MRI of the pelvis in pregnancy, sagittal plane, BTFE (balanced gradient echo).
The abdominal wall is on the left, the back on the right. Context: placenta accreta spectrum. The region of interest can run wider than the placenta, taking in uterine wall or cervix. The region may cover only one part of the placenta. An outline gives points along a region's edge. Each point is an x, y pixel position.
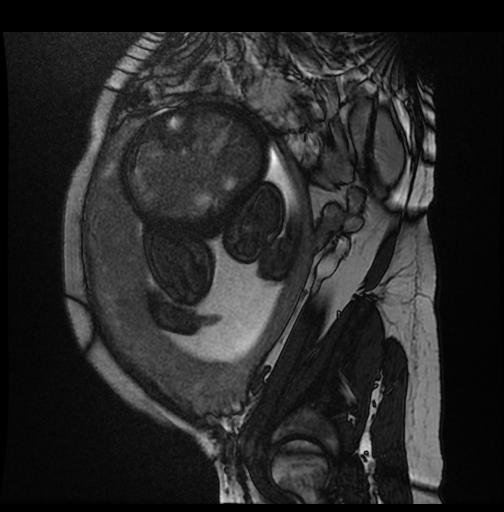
Region of interest for placenta accreta: outline (137, 117) (119, 176) (137, 222) (136, 259) (146, 312) (172, 344) (190, 356) (257, 368) (235, 412) (198, 413) (171, 399) (139, 369) (103, 323) (87, 272) (84, 215) (91, 184) (117, 133).
Measurements: The region takes up about 6% of the picture's area.